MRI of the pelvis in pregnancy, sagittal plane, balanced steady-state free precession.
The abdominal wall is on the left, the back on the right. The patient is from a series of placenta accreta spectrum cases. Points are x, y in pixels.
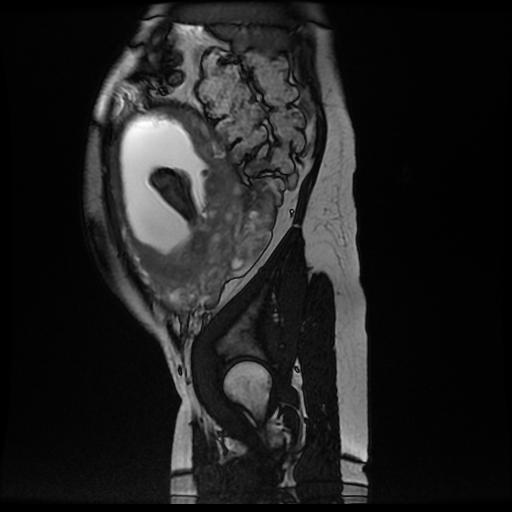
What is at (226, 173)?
Placenta.
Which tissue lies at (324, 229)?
Subcutaneous fat.
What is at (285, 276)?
Gluteal muscle.
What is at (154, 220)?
Amniotic fluid.
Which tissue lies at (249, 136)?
Maternal bowel.